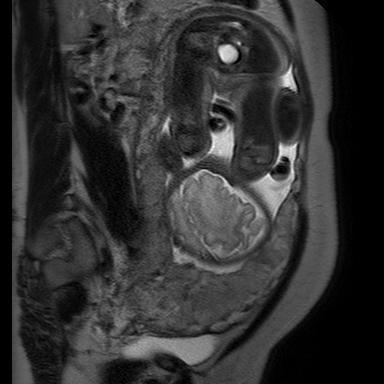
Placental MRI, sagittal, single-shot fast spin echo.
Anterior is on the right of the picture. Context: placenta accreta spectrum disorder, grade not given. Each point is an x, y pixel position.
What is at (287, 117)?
Fetal limb.
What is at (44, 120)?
Paraspinal muscle.
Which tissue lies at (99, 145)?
Iliopsoas muscle.
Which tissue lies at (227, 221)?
Fetal brain.
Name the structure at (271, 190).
Amniotic fluid.